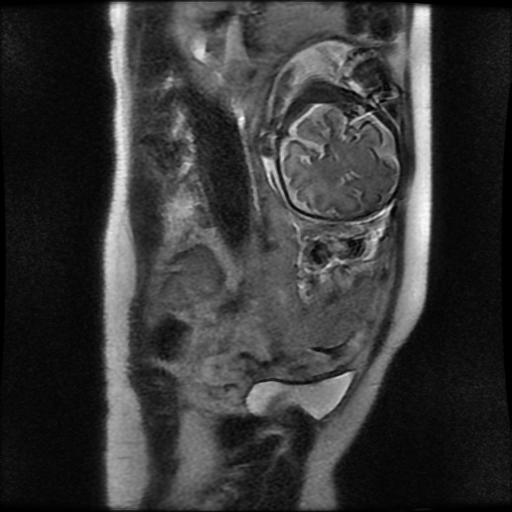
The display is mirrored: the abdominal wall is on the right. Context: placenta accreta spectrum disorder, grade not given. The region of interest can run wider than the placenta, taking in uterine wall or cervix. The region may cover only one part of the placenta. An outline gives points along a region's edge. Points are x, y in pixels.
Sagittal MRI of a pregnant patient, single-shot TSE.
From top to bottom the placenta accreta region of interest covers roughly 45% of the picture.
Position of the placenta accreta region of interest: outline (258, 179) (253, 181) (246, 297) (230, 342) (201, 366) (210, 392) (238, 401) (258, 382) (276, 379) (306, 384) (345, 365) (372, 327) (386, 294) (393, 243) (393, 205) (373, 274) (359, 277) (344, 270) (303, 300) (297, 278) (298, 228) (281, 200).